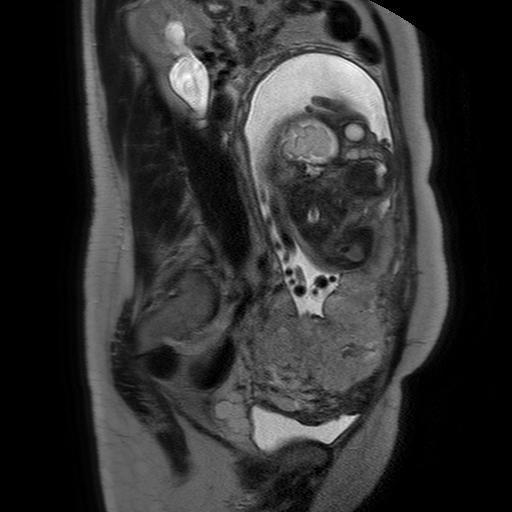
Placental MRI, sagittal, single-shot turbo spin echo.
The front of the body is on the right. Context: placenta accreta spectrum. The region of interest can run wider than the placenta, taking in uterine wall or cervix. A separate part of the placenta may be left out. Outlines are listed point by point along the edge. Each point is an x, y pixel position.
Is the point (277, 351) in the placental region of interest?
Yes.
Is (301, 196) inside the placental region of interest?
No, it is outside.
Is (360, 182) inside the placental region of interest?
No.
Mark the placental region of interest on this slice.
Placental region of interest: outline 404,183 372,264 341,275 341,285 324,302 326,321 296,316 279,264 268,252 236,341 250,394 276,414 323,426 363,410 383,384 404,301.